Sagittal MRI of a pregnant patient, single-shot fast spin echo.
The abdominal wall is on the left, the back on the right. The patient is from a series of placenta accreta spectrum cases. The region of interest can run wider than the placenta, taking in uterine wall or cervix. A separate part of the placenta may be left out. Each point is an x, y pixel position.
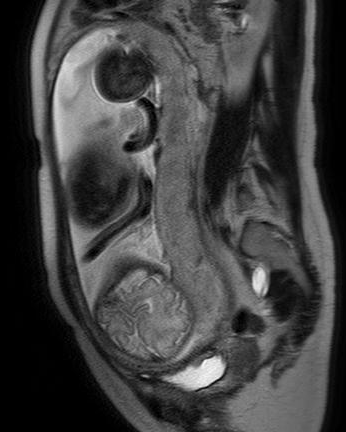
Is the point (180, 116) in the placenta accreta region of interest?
Yes, it is inside.
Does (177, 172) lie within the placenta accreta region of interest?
Yes.
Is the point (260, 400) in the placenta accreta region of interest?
No, it lies outside the region.